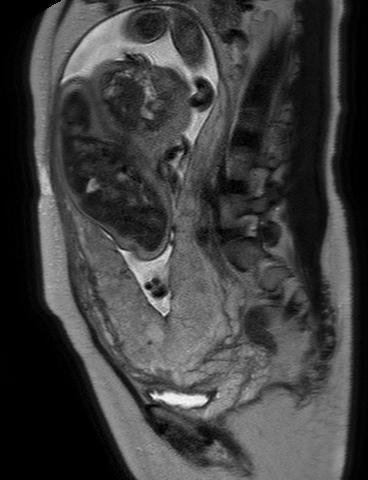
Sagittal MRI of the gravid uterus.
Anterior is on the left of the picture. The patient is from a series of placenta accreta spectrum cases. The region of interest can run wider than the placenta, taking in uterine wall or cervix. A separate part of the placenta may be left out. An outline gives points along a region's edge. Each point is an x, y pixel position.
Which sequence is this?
Single-shot turbo spin echo.
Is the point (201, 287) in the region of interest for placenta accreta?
Yes, it lies within the region.
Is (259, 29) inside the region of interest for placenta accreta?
No, it is outside.
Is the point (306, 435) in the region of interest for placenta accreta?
No, it is outside.
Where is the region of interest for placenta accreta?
Region of interest for placenta accreta: outline 222,81 227,105 207,203 211,233 245,299 241,328 219,379 189,387 143,382 111,352 87,305 74,274 64,196 112,241 145,301 167,318 180,198.